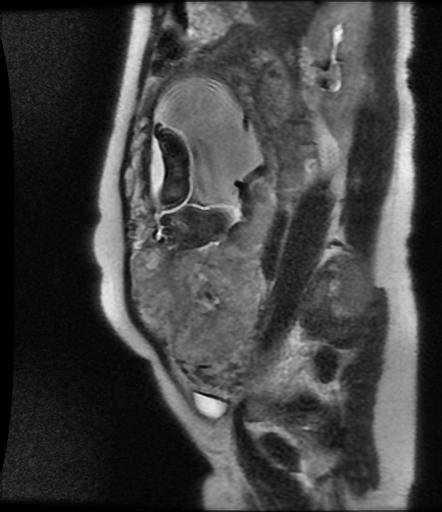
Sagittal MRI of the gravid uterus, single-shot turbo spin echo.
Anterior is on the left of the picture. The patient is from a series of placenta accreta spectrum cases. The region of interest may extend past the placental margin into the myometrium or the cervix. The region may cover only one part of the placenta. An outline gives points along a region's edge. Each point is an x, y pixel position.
Position of the region of interest for placenta accreta: outline 275,171 278,205 266,236 265,305 253,354 234,392 200,385 134,309 130,266 136,252 208,253 224,246 247,221 244,203 253,188.
From top to bottom the region covers roughly 45% of the picture. It is at most about 50% as thick as it is long.